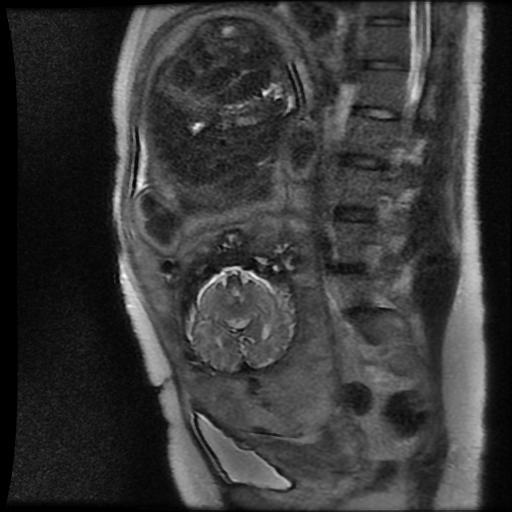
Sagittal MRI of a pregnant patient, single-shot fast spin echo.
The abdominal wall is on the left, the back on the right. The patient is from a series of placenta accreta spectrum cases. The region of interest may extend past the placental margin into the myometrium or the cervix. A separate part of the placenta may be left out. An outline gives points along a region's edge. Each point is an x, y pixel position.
The region of interest for placenta accreta takes up about 8% of the picture's area.
Region of interest for placenta accreta: outline (303, 199) (312, 213) (312, 246) (325, 295) (334, 389) (356, 443) (357, 467) (332, 482) (296, 476) (271, 464) (258, 449) (240, 445) (206, 418) (171, 366) (130, 250) (132, 234) (151, 249) (161, 269) (181, 353) (190, 366) (214, 376) (248, 379) (288, 357) (296, 340) (300, 303) (293, 281) (295, 253) (289, 235) (289, 209).